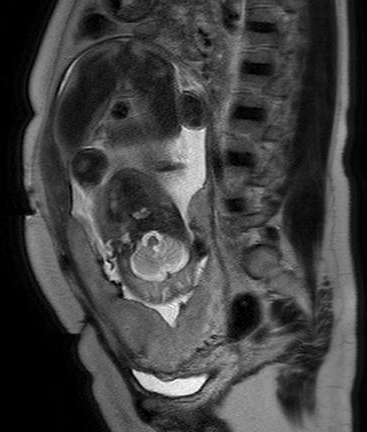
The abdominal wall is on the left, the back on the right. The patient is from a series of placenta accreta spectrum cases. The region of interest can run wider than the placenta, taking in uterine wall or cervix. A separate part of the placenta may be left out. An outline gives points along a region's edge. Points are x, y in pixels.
Sagittal MRI of the gravid uterus, single-shot TSE.
- The region of interest for placenta accreta spans about 45% of the picture's height.
- It fills about 7% of the picture.
Region of interest for placenta accreta: outline 203,186 212,186 212,244 223,270 226,292 219,341 241,348 237,360 225,366 199,373 159,373 145,369 131,355 82,288 66,252 65,228 71,216 102,275 113,282 120,295 159,313 173,328 195,296 210,262 208,249 189,218 188,203.